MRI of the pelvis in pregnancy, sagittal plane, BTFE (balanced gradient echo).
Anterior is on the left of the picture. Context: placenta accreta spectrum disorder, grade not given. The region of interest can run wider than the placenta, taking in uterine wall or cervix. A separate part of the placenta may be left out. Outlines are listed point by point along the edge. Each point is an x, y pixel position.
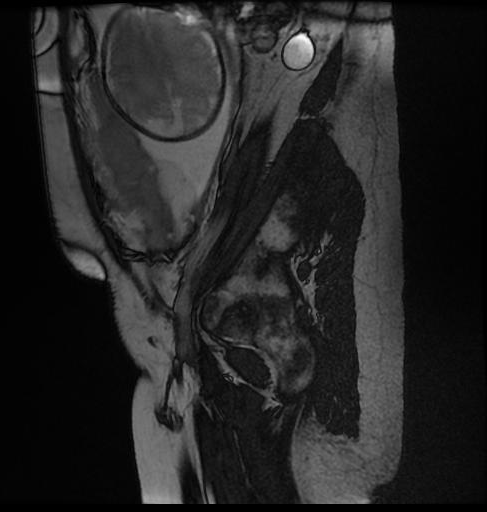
- The placenta accreta region of interest takes up about 3% of the picture's area.
Placenta accreta region of interest: outline 96,67 113,109 160,165 172,233 157,253 135,249 111,218 113,201 81,138 76,103.